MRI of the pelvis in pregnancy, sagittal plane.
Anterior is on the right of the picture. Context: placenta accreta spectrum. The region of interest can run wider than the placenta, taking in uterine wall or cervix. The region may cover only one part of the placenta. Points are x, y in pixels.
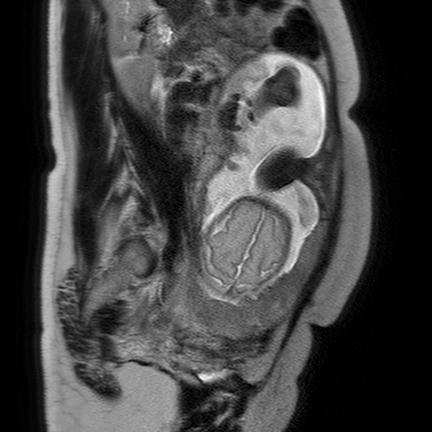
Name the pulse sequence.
Single-shot turbo spin echo (ssh-TSE).
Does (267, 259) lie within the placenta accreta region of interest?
No, it lies outside the region.
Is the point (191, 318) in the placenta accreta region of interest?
Yes, it lies within the region.
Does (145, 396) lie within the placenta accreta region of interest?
No, it lies outside the region.